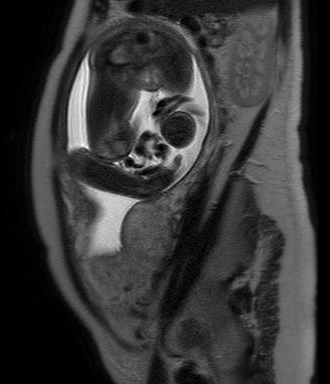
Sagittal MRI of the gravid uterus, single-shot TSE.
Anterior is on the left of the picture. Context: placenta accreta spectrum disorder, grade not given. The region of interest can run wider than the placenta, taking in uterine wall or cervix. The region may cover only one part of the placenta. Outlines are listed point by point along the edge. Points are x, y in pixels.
The placenta accreta region of interest takes up about 5% of the picture's area.
Position of the placenta accreta region of interest: outline 159,197 175,201 181,211 167,268 153,305 122,308 97,292 80,270 80,261 120,255 129,211 138,202.